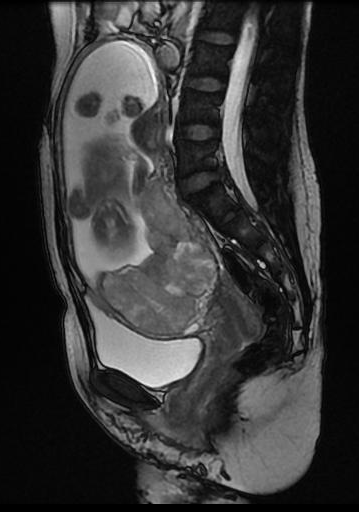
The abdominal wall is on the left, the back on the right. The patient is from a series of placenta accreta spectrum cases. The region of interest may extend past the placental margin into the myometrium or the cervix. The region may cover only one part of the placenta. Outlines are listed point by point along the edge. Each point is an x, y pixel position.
MRI of the pelvis in pregnancy, sagittal plane, BTFE (balanced gradient echo).
Region of interest for placenta accreta: outline 161,176 174,181 178,202 204,222 224,279 241,291 258,319 258,337 240,351 208,353 192,336 147,337 103,313 88,296 87,285 96,284 98,275 136,266 153,253 137,200.
Measurements: The region spans about 35% of the picture's height.